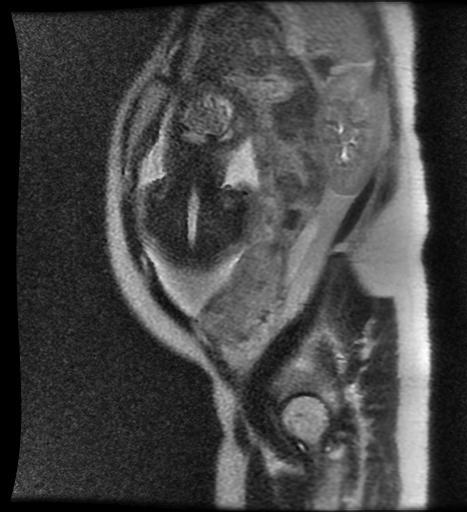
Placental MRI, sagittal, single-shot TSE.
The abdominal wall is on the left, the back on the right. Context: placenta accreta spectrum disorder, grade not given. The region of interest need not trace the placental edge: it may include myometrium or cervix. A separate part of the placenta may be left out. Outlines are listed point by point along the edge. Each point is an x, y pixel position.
Placental region of interest: outline (259, 128) (284, 211) (281, 310) (251, 343) (230, 347) (199, 326) (197, 311) (230, 279) (251, 243) (264, 173).
From top to bottom the region covers roughly 45% of the picture. It takes up about 3% of the picture's area.